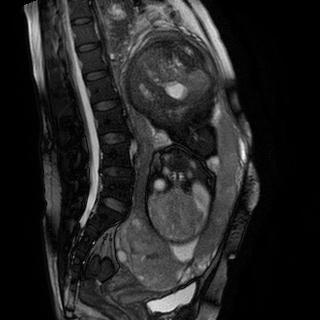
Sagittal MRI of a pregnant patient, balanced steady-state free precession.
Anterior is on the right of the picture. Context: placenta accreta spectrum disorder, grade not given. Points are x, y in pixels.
Position of the maternal bowel: (115, 44).
Position of the maternal vertebral body: (114, 121).
Position of the placenta: (229, 134).
Position of the fetal limb: (184, 145).
Position of the cervix: (132, 287).
Position of the rectum or sigmoid colon: (87, 292).